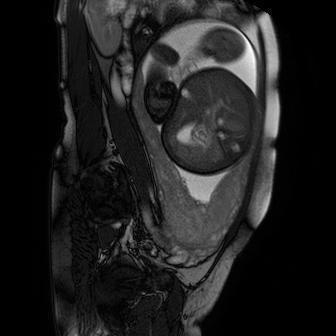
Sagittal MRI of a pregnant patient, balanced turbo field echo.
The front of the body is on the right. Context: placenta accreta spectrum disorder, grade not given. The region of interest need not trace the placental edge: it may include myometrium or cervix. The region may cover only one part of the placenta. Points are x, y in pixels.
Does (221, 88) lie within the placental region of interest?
No, it is outside.
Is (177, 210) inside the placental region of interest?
Yes, it is inside.